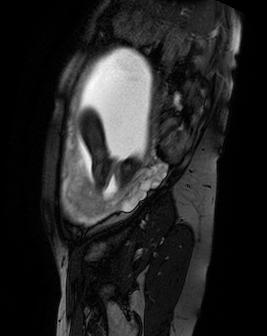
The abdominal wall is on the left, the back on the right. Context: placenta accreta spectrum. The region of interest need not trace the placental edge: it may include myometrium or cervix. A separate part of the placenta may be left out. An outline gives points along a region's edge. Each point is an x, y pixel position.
Sagittal MRI of the gravid uterus.
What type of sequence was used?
Balanced steady-state free precession.
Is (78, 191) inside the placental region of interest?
Yes, it lies within the region.
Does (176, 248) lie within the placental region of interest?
No, it lies outside the region.
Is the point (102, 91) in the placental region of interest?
No, it is outside.
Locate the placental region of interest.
Placental region of interest: outline (67, 120) (76, 136) (86, 176) (108, 206) (108, 211) (93, 223) (71, 219) (63, 210).